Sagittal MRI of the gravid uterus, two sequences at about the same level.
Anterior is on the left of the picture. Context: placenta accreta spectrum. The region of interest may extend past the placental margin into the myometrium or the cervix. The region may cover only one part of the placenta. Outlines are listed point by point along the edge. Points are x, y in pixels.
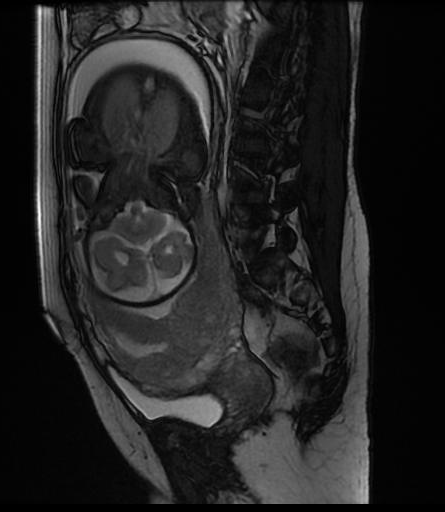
Image 1, balanced turbo field echo: placenta accreta region of interest, outline 214,191 238,288 243,346 272,386 267,399 237,408 206,392 165,402 139,391 112,365 76,285 76,268 108,306 155,320 166,316 199,274 199,213.
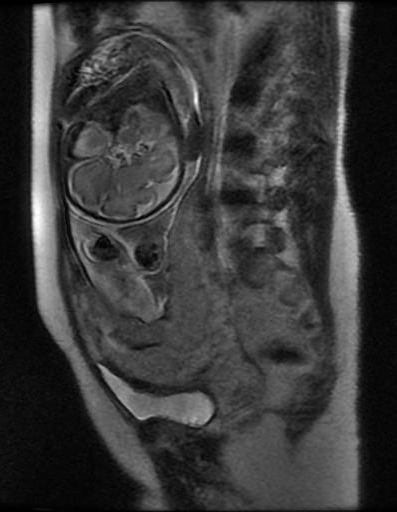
Image 2, single-shot fast spin echo: region of interest, outline 201,179 240,351 263,374 257,400 224,411 204,391 157,397 131,389 93,356 65,280 62,207 78,263 104,300 147,323 162,320 168,313 164,261 172,226 183,198.